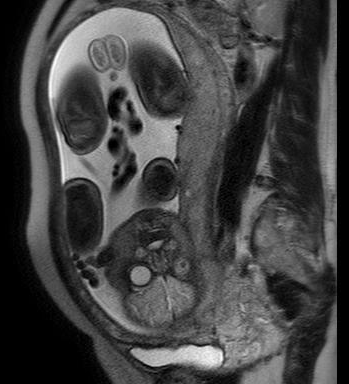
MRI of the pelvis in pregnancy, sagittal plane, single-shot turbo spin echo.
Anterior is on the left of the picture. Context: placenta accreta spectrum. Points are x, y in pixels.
Amniotic fluid: (111, 23) and (158, 138).
Paraspinal muscle: (305, 38) and (296, 138).
Iliopsoas muscle: (243, 155).
Fetal limb: (83, 220).